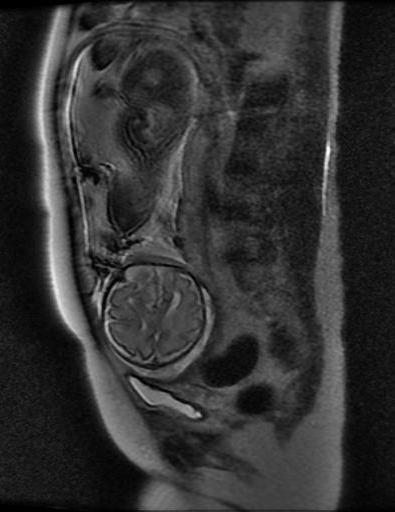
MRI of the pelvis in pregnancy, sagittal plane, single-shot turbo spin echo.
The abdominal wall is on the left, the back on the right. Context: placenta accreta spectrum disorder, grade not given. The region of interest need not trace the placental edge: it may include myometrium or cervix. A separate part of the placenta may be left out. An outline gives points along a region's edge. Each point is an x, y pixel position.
- The region of interest for placenta accreta takes up about 2% of the picture's area.
- It spans about 35% of the picture's height.
Region of interest for placenta accreta: outline 208,117 215,125 207,157 204,192 206,246 220,308 187,261 181,228 184,145 196,125.